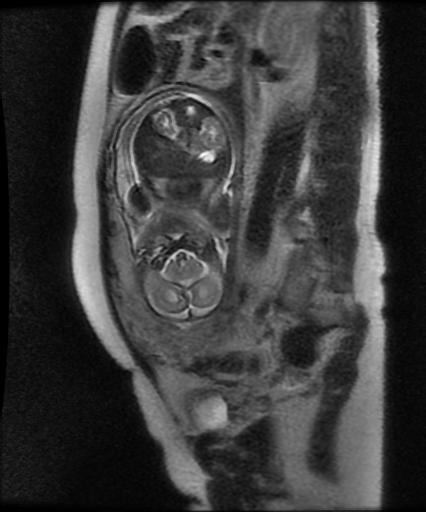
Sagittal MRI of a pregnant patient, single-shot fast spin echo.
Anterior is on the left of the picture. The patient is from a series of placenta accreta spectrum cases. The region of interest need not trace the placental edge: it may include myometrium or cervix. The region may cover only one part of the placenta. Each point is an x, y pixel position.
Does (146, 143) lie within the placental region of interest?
No, it lies outside the region.
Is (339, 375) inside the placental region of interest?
No, it lies outside the region.
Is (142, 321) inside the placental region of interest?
Yes.